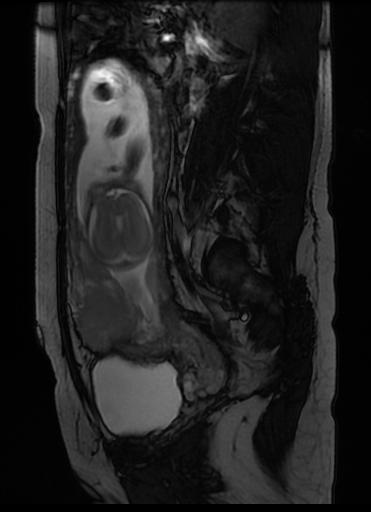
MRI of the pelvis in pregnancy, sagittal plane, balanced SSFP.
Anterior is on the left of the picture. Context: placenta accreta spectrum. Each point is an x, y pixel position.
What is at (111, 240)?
Fetal brain.
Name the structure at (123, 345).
Placenta.
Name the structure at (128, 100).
Amniotic fluid.
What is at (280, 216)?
Paraspinal muscle.
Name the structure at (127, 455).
Pubic bone.